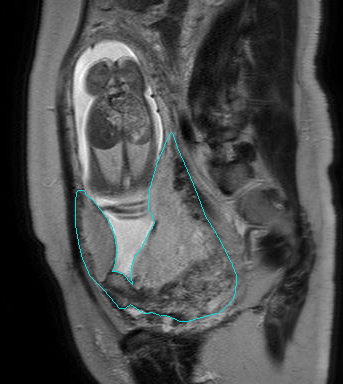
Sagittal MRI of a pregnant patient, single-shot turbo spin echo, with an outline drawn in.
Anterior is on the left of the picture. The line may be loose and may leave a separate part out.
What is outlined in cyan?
The region of interest for placenta accreta. It spans about 50% of the picture's height. It fills about 10% of the picture.